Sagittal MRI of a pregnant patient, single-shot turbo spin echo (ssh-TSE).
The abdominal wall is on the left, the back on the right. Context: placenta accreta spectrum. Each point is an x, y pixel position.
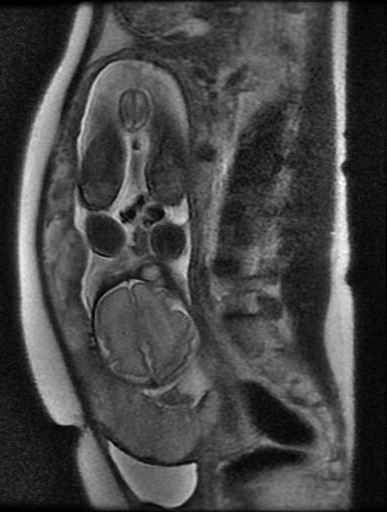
{"iliopsoas muscle": "(258, 160)", "fetal trunk": "(93, 173)", "paraspinal muscle": "(310, 202)", "fetal brain": "(116, 320) and (156, 351)", "placenta": "(82, 363) and (148, 438)", "rectum or sigmoid colon": "(293, 482)", "maternal bladder": "(160, 483)"}